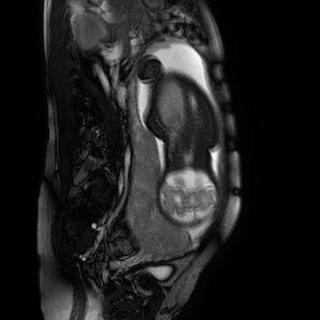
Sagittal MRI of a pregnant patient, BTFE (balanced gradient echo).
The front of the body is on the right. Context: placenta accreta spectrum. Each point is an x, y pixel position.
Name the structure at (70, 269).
Gluteal muscle.
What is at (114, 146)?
Iliopsoas muscle.
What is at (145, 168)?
Placenta.
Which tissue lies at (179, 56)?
Amniotic fluid.
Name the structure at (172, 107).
Fetal trunk.